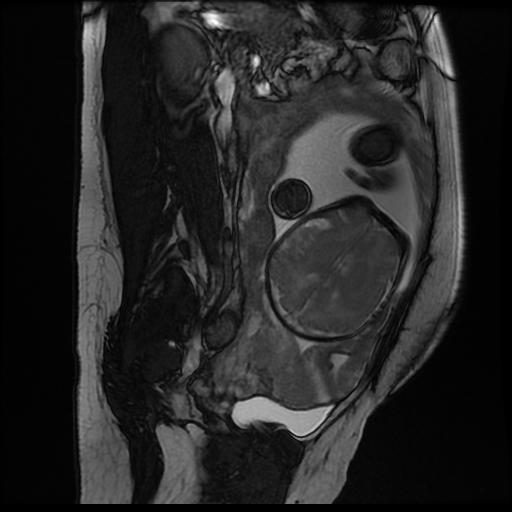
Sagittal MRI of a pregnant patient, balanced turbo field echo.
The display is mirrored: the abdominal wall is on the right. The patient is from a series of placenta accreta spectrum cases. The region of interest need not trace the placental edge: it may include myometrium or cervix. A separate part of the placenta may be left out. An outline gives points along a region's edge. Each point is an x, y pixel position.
- The placental region of interest fills about 6% of the picture.
Position of the placental region of interest: outline 310,105 279,107 251,131 236,200 244,310 216,364 227,398 262,392 287,405 325,402 359,375 371,336 388,310 352,335 305,341 272,315 260,280 275,223 266,198 281,167 286,136 306,117.